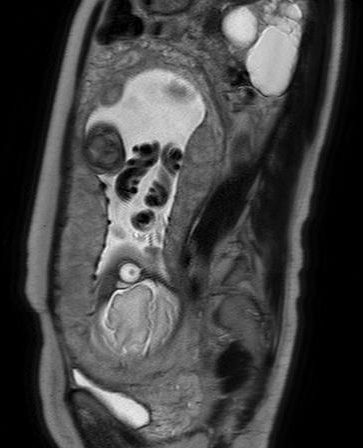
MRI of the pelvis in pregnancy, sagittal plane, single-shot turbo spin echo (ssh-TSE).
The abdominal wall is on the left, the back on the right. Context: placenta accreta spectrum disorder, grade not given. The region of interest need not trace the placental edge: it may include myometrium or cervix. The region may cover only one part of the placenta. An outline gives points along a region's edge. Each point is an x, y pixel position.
- From top to bottom the placenta accreta region of interest covers roughly 70% of the picture.
Placenta accreta region of interest: outline (86, 103) (84, 155) (103, 195) (106, 214) (105, 238) (90, 289) (89, 344) (102, 358) (126, 367) (146, 365) (178, 332) (182, 295) (169, 267) (165, 229) (191, 136) (213, 113) (221, 124) (223, 136) (217, 164) (178, 257) (179, 276) (194, 303) (192, 369) (199, 389) (196, 400) (182, 409) (148, 404) (85, 373) (61, 332) (53, 289) (56, 244) (74, 127).